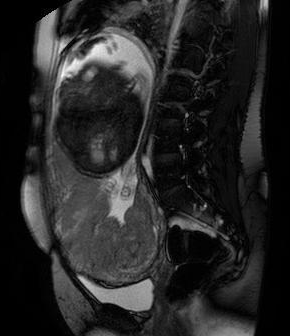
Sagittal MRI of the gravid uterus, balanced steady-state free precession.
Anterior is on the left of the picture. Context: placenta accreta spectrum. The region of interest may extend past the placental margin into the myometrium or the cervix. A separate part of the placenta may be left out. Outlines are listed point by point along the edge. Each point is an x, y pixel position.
Position of the placental region of interest: outline (52, 133) (69, 165) (104, 195) (107, 208) (102, 216) (122, 227) (134, 201) (140, 164) (160, 212) (167, 259) (175, 266) (163, 278) (149, 276) (135, 284) (110, 287) (76, 268) (54, 230) (45, 180).
From top to bottom the region covers roughly 45% of the picture. It fills about 10% of the picture.